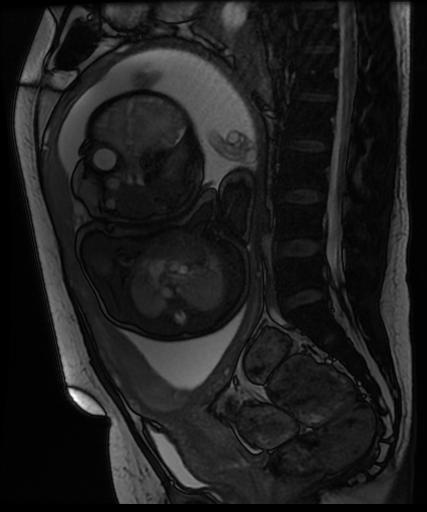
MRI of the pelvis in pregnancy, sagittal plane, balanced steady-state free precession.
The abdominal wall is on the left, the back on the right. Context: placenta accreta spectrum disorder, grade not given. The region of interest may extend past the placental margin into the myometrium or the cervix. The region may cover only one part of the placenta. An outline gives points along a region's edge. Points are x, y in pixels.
The placenta accreta region of interest fills about 6% of the picture.
{"placenta accreta region of interest": "outline 110,54 108,67 72,100 55,141 55,153 69,202 71,246 77,270 89,286 102,318 136,350 166,386 177,390 200,390 213,385 208,400 212,412 226,423 249,454 246,461 234,470 196,472 188,466 162,427 128,406 107,372 91,325 68,280 43,187 41,152 51,118 65,92 97,59"}